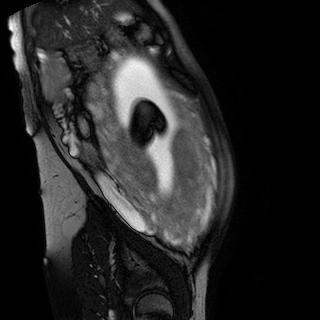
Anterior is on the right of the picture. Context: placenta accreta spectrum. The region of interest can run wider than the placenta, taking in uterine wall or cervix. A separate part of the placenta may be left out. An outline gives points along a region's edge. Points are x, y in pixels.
Sagittal MRI of a pregnant patient, balanced turbo field echo.
The placental region of interest takes up about 8% of the picture's area.
{"placental region of interest": "outline 195,128 177,133 173,141 176,182 168,200 155,195 157,168 124,133 110,134 102,143 120,193 161,239 182,251 190,251 203,236 218,200 213,147"}